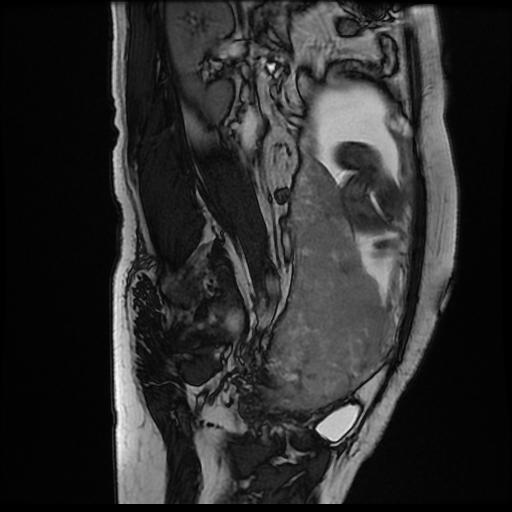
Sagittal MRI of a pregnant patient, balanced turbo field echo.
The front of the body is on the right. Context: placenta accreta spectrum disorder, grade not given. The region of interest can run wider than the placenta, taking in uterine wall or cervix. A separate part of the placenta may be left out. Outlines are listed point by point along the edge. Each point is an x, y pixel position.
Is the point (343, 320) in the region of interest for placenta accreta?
Yes.
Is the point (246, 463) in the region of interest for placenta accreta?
No, it lies outside the region.
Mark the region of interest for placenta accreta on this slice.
Region of interest for placenta accreta: outline (307, 154) (289, 212) (292, 280) (267, 366) (288, 403) (318, 407) (344, 399) (382, 365) (391, 328) (377, 282) (359, 272) (332, 180).